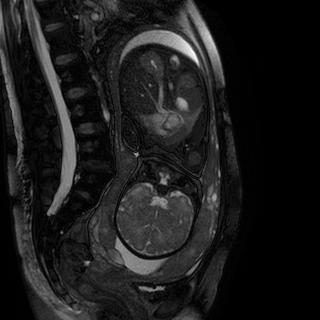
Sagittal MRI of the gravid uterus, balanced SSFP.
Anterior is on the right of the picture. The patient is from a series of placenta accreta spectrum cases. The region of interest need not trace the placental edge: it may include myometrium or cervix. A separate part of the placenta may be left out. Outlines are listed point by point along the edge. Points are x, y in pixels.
From top to bottom the region of interest for placenta accreta covers roughly 50% of the picture.
Position of the region of interest for placenta accreta: outline 216,125 210,127 207,167 203,181 204,198 194,234 186,249 151,275 140,276 132,273 112,248 114,233 111,227 111,210 124,180 135,166 134,156 122,150 116,151 115,174 90,221 90,243 95,258 89,266 88,274 95,283 104,289 113,289 126,282 166,282 191,274 212,242 219,219 220,168.